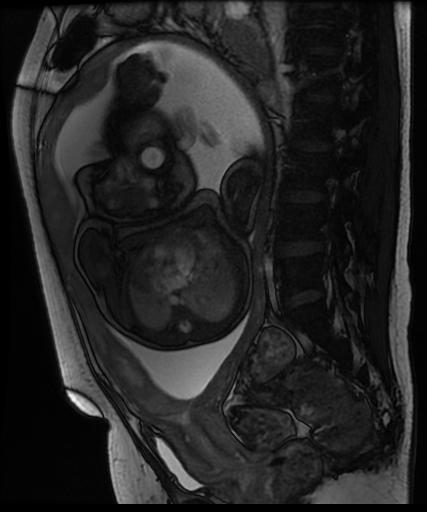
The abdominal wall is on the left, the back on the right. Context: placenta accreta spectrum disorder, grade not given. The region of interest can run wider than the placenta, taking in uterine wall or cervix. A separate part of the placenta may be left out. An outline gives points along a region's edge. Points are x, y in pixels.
Sagittal MRI of the gravid uterus, balanced SSFP.
- The placental region of interest fills about 7% of the picture.
Position of the placental region of interest: outline (100, 49) (107, 65) (98, 89) (71, 107) (52, 139) (55, 171) (72, 219) (69, 238) (74, 268) (110, 334) (169, 398) (192, 398) (204, 389) (238, 346) (249, 321) (262, 323) (222, 400) (226, 423) (245, 451) (242, 461) (225, 469) (187, 469) (170, 443) (127, 406) (96, 357) (51, 243) (34, 177) (40, 128) (53, 100).